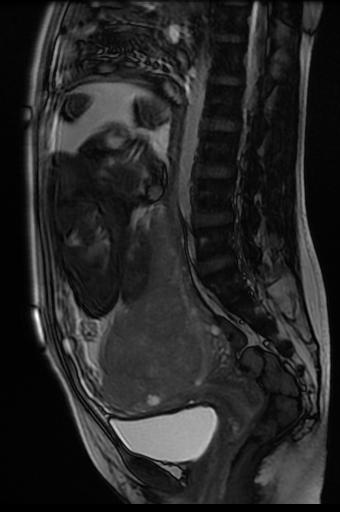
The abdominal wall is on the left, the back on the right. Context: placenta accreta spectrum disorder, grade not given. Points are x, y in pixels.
MRI of the pelvis in pregnancy, sagittal plane, balanced turbo field echo.
Amniotic fluid: (113, 100) and (59, 136).
Maternal vertebral body: (224, 101) and (213, 195).
Fetal trunk: (87, 188).
Placenta: (133, 367).
Maternal bladder: (185, 437).
Subcutaneous fat: (290, 471).